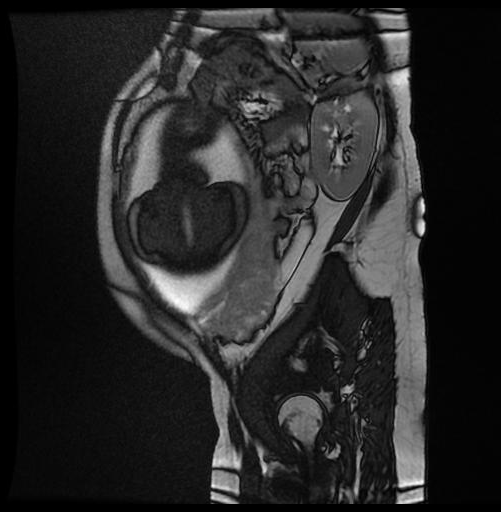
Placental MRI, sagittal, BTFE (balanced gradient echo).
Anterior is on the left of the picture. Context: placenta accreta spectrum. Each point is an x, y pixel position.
{"maternal liver": "(347, 62)", "maternal kidney": "(360, 152)", "fetal brain": "(211, 215) and (163, 233)", "placenta": "(256, 251)", "iliopsoas muscle": "(280, 379)"}